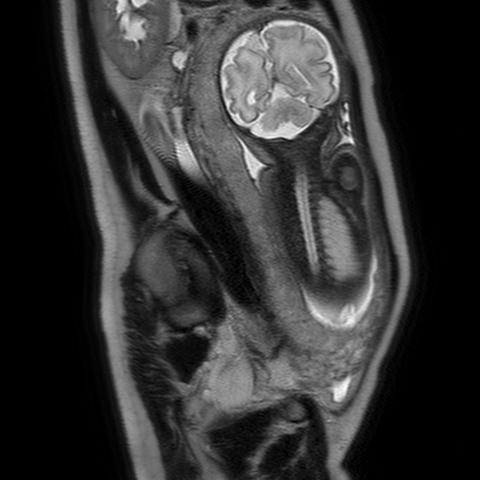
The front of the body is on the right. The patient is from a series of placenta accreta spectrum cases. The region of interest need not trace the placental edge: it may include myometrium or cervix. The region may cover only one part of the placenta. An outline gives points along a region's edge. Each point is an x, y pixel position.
Sagittal MRI of the gravid uterus, single-shot turbo spin echo.
The placenta accreta region of interest fills about 6% of the picture. It spans about 75% of the picture's height.
Position of the placenta accreta region of interest: outline (236, 13) (206, 31) (189, 58) (184, 123) (243, 251) (254, 291) (290, 349) (291, 364) (302, 381) (324, 383) (357, 367) (365, 351) (320, 327) (302, 308) (269, 243) (236, 139) (221, 118) (212, 85) (218, 51) (235, 27) (273, 14).